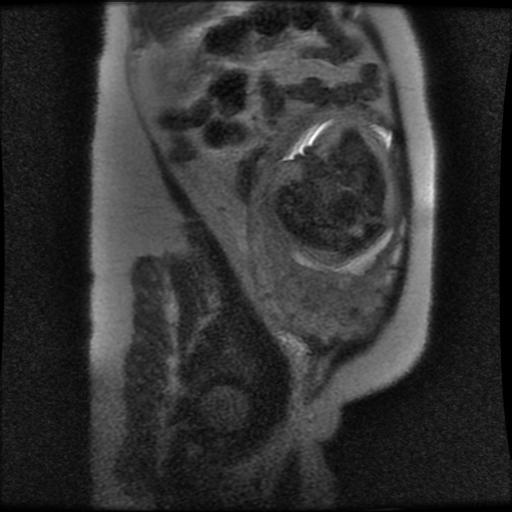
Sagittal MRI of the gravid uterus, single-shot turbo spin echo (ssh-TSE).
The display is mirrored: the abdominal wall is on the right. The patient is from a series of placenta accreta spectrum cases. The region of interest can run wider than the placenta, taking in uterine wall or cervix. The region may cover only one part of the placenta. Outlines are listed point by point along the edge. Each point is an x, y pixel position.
Region of interest for placenta accreta: outline (255, 188) (248, 238) (255, 290) (290, 332) (317, 346) (353, 343) (382, 315) (398, 268) (403, 207) (379, 258) (363, 274) (347, 276) (293, 264) (290, 246) (265, 217).
The region spans about 30% of the picture's height.